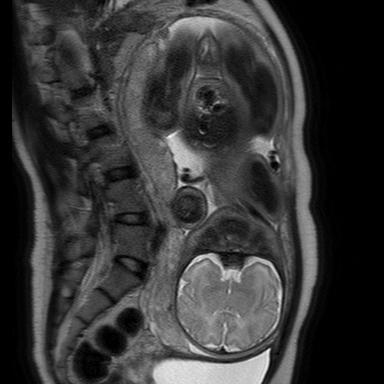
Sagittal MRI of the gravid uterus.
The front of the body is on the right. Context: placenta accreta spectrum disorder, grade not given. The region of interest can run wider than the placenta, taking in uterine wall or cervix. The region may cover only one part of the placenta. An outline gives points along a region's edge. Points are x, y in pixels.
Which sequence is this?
Single-shot turbo spin echo (ssh-TSE).
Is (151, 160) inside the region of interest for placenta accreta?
Yes, it lies within the region.
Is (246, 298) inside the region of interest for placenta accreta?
No.
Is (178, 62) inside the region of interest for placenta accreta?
No, it lies outside the region.
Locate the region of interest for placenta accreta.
Region of interest for placenta accreta: outline 151,39 141,41 126,61 118,98 124,136 148,199 159,221 168,228 139,303 151,326 153,338 169,350 185,353 189,347 172,321 169,303 180,237 168,203 175,189 174,166 167,145 152,135 139,118 141,97 156,56.